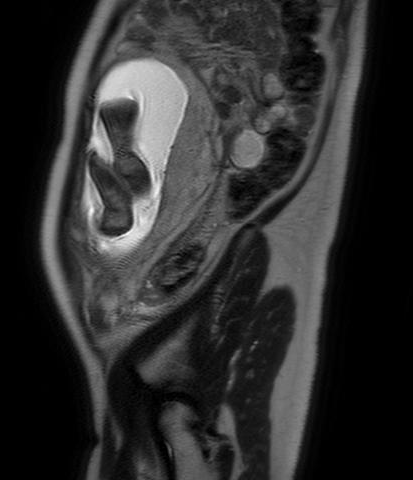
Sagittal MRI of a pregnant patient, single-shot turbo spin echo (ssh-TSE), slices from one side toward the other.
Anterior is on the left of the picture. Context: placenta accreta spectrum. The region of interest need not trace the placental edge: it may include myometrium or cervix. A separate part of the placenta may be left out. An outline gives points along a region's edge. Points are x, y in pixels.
Image 1: placental region of interest, outline 174,61 197,76 218,112 220,162 209,197 190,225 164,241 153,236 170,154 190,101.
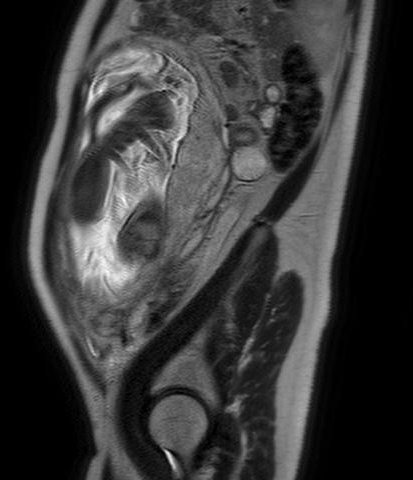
Image 2: region of interest, outline 151,34 191,48 211,76 229,154 223,192 198,248 168,275 159,271 169,240 167,204 201,87 193,70 152,45.
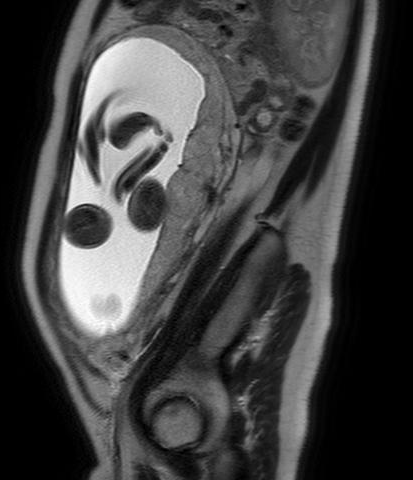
Image 3: region of interest, outline 160,23 191,30 216,60 241,134 236,166 195,254 177,281 143,311 142,279 164,235 169,188 207,98 204,76 194,63 168,42 135,31.
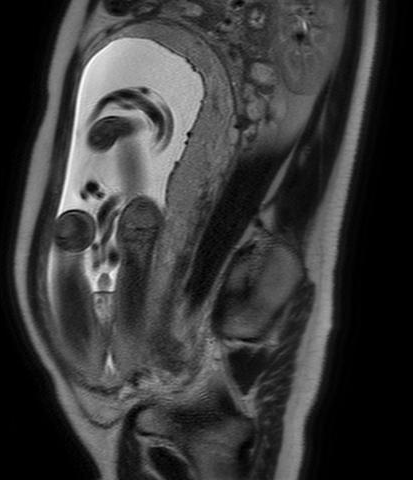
Image 4: region of interest, outline 140,19 176,21 209,44 230,81 241,124 229,173 195,242 179,293 155,331 146,320 154,265 171,214 167,188 206,91 203,75 184,52 139,36 113,38.
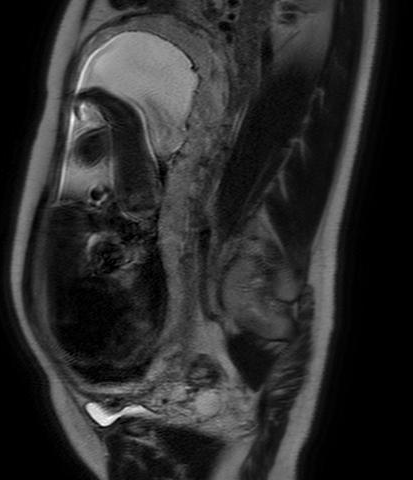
Image 5: region of interest, outline 155,12 197,24 220,43 232,97 224,143 196,219 190,313 179,333 165,345 170,277 160,249 157,217 174,159 186,141 201,82 192,59 176,43 152,31 118,34 80,56 85,43 102,24 130,13.
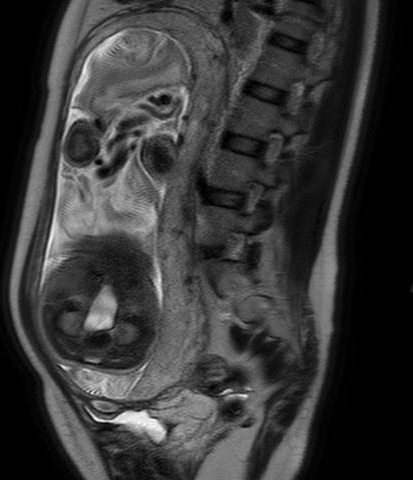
Image 6: region of interest, outline 147,5 178,7 203,17 222,39 228,63 221,100 195,180 195,255 204,319 199,359 186,384 146,400 126,400 160,348 165,286 158,235 163,200 179,164 188,126 195,87 194,57 185,42 163,27 149,24 122,27 83,55 83,45 100,24.
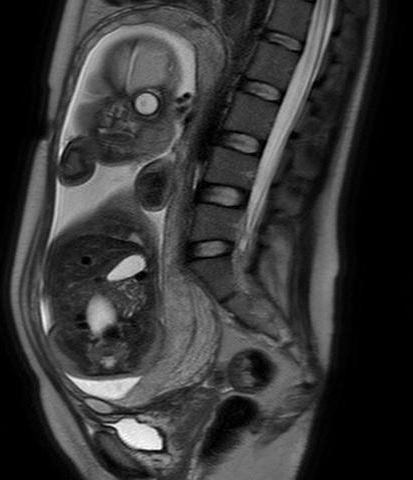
Image 7: region of interest, outline 172,3 197,11 215,29 226,52 196,138 184,222 187,263 212,301 217,324 216,348 208,369 183,391 216,392 201,427 195,431 165,416 131,410 116,401 151,373 167,337 162,249 175,193 179,150 197,100 195,48 185,33 173,28 131,22 116,26 81,49 86,33 106,15 134,4.
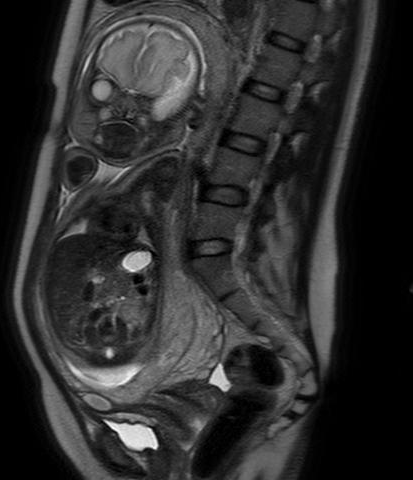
Image 8: region of interest, outline 147,2 191,4 211,13 228,35 233,73 211,140 192,171 190,184 184,267 215,303 225,323 220,357 199,381 217,389 217,404 185,451 154,418 95,411 80,394 129,384 156,353 163,324 168,221 189,139 205,114 209,76 206,45 186,22 157,14 133,14 91,30 101,17.
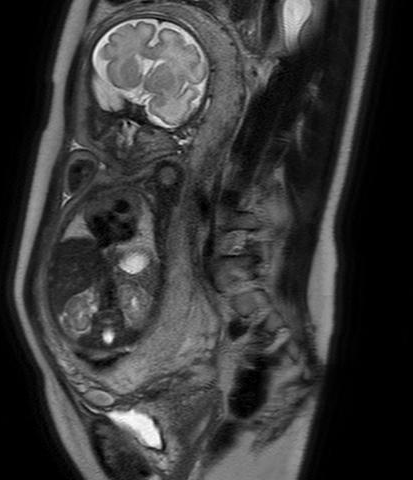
Image 9: region of interest, outline 179,2 208,9 224,23 236,47 242,94 225,149 198,191 195,208 198,276 213,317 212,353 205,366 154,391 136,393 99,380 75,358 90,365 119,360 147,340 160,317 170,226 181,198 187,157 213,98 216,69 207,44 181,17 138,11 104,20 133,4.
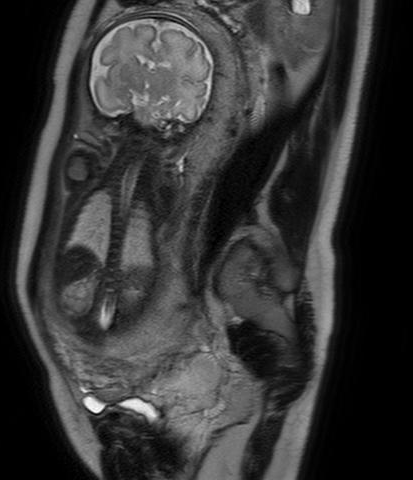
Image 10: region of interest, outline 163,3 208,7 229,28 242,62 246,104 231,146 203,201 190,257 196,307 192,334 168,366 136,395 113,399 97,396 81,380 95,351 141,326 161,302 188,153 207,126 219,96 216,52 204,29 186,13 158,4.
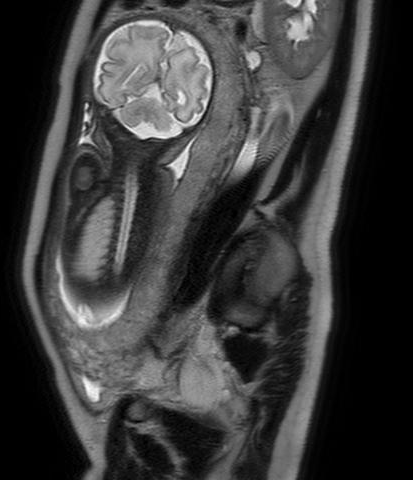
Image 11: region of interest, outline 196,13 226,31 243,58 248,123 189,251 178,291 142,349 141,364 130,381 108,383 75,367 67,351 112,327 130,308 163,243 196,139 211,118 220,85 214,51 197,27 159,14.
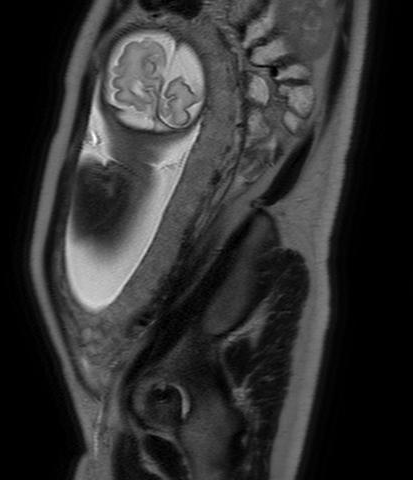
Image 12: region of interest, outline 177,17 213,25 229,50 243,101 244,139 225,190 173,285 129,345 98,366 79,345 66,308 73,296 87,312 103,314 126,288 151,248 207,115 213,86 205,54 172,20.